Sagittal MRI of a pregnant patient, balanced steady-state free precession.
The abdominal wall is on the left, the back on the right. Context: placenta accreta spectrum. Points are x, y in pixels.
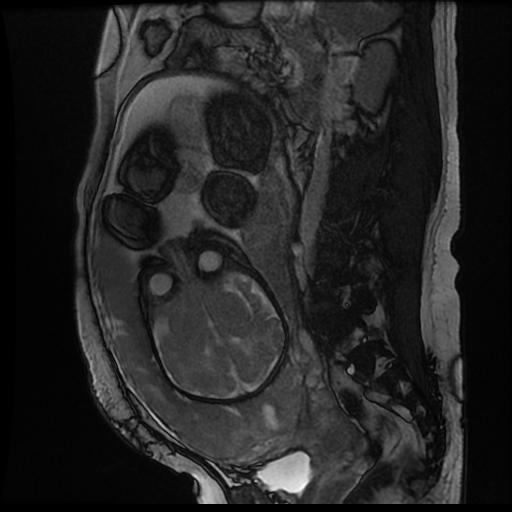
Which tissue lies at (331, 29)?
Maternal bowel.
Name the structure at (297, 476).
Maternal bladder.
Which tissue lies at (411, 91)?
Paraspinal muscle.
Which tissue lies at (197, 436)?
Placenta.
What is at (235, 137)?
Fetal limb.